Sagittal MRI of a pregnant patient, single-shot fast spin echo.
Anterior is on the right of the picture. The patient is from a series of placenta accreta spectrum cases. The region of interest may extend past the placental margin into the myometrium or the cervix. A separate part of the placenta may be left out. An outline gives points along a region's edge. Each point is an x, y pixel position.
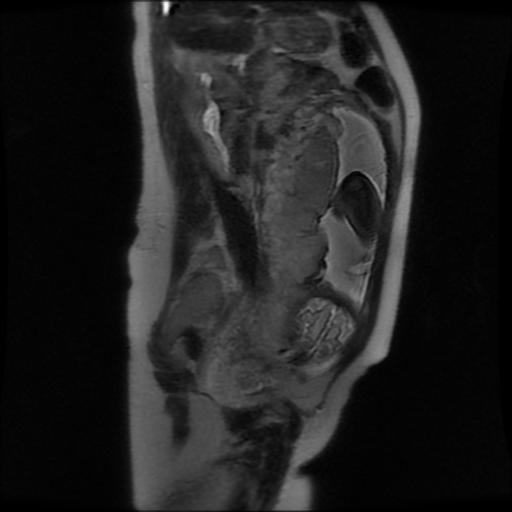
Placental region of interest: outline 309,99 294,108 277,131 263,181 265,279 254,312 254,340 265,356 277,363 292,361 282,336 281,315 307,284 325,246 324,232 315,228 315,219 332,177 339,122 330,106.
- The region is at most about 25% as thick as it is long.
- From top to bottom the region covers roughly 50% of the picture.